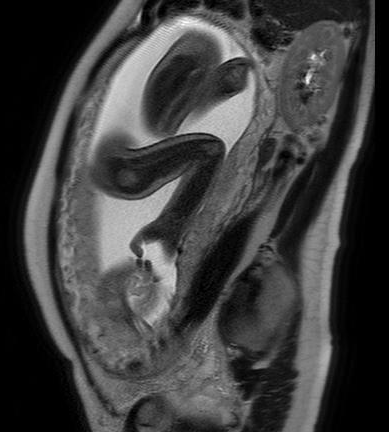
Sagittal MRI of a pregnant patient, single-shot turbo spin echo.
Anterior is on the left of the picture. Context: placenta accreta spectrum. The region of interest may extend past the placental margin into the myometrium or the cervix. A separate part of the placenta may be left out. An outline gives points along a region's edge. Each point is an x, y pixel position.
- The region of interest for placenta accreta takes up about 9% of the picture's area.
- From top to bottom the region covers roughly 55% of the picture.
Position of the region of interest for placenta accreta: outline 239,143 247,164 246,200 204,253 187,294 179,320 185,343 184,359 162,375 137,381 106,373 83,350 65,306 59,277 56,231 60,202 77,167 81,164 84,168 92,194 92,234 100,274 95,288 100,306 111,324 145,335 163,321 173,305 180,248.